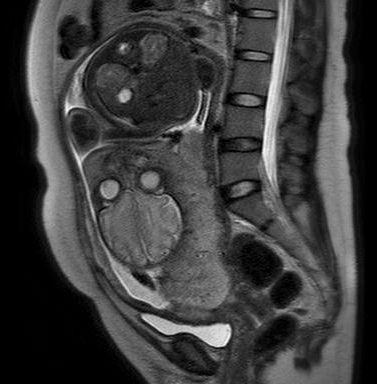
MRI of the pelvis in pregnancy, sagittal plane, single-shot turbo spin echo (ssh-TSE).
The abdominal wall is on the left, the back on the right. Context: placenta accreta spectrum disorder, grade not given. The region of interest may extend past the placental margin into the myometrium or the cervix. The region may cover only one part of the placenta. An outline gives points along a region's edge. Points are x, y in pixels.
The placental region of interest takes up about 8% of the picture's area. At its thickest the region measures about 35% of its long extent.
Placental region of interest: outline 185,132 213,133 216,188 228,226 228,259 234,274 274,308 262,327 252,329 230,318 192,320 165,312 168,301 158,289 159,273 181,248 187,210 152,146 153,140 174,149.